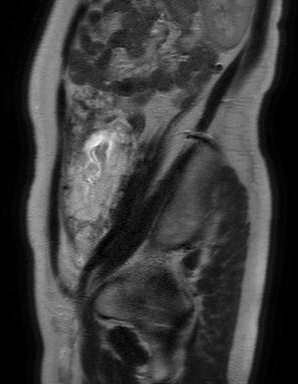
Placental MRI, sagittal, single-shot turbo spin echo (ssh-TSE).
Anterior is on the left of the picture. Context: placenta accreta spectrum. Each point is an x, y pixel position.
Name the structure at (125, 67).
Maternal bowel.
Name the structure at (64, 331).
Subcutaneous fat.
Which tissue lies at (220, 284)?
Gluteal muscle.
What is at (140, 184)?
Iliopsoas muscle.
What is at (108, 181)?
Placenta.